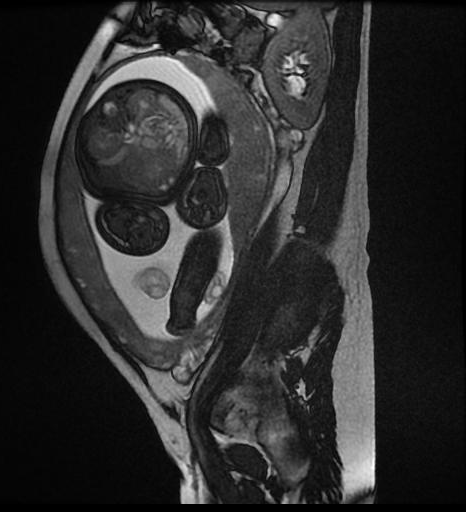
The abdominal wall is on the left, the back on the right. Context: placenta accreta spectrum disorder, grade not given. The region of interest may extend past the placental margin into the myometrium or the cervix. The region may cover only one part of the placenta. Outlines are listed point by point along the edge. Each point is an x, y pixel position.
MRI of the pelvis in pregnancy, sagittal plane, balanced SSFP.
Position of the placenta accreta region of interest: outline (197, 51) (254, 97) (266, 116) (276, 150) (270, 188) (249, 234) (212, 351) (191, 377) (180, 382) (168, 368) (150, 366) (123, 346) (90, 311) (73, 284) (62, 254) (58, 182) (64, 147) (73, 127) (73, 158) (93, 244) (133, 324) (151, 340) (181, 341) (202, 323) (224, 297) (233, 274) (235, 245) (225, 181) (228, 129) (214, 94) (174, 55).
- The region takes up about 7% of the picture's area.
- It spans about 65% of the picture's height.